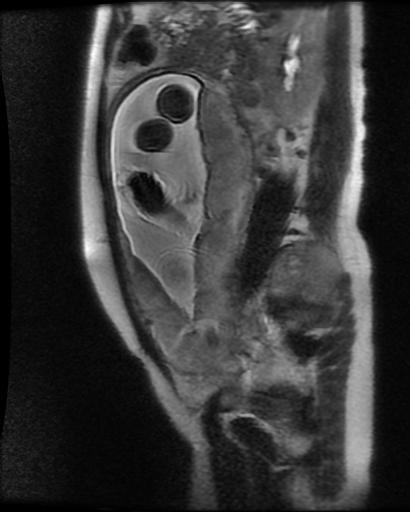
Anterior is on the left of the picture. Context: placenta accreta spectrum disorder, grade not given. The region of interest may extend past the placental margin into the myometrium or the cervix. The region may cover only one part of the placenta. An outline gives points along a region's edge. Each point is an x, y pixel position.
Placental MRI, sagittal.
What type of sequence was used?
Single-shot turbo spin echo.
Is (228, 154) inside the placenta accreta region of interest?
Yes.
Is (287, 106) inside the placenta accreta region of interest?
No.
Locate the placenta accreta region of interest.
Placenta accreta region of interest: outline 211,81 225,92 249,134 253,173 253,204 236,284 243,304 241,362 240,370 229,374 176,370 154,345 136,312 124,273 124,258 133,257 171,304 191,319 197,289 196,250 207,223 201,94.